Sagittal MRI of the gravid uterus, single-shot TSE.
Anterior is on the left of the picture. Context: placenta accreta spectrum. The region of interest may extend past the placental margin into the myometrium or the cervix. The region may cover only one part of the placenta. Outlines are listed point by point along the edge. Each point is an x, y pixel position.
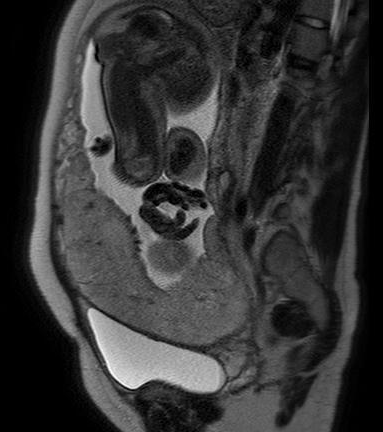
Position of the placental region of interest: outline (79, 149) (92, 187) (133, 231) (146, 276) (158, 291) (179, 284) (205, 255) (206, 227) (213, 217) (249, 292) (251, 318) (214, 346) (193, 346) (152, 337) (98, 309) (65, 274) (56, 235) (56, 179).
- The region fills about 11% of the picture.